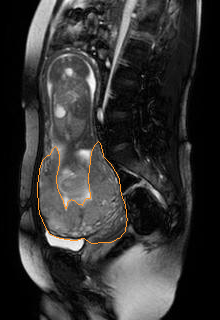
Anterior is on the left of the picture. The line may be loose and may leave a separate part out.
Sagittal MRI of the gravid uterus, balanced steady-state free precession, with an outline drawn in.
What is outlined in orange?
The placenta accreta region of interest. From top to bottom the region covers roughly 30% of the picture.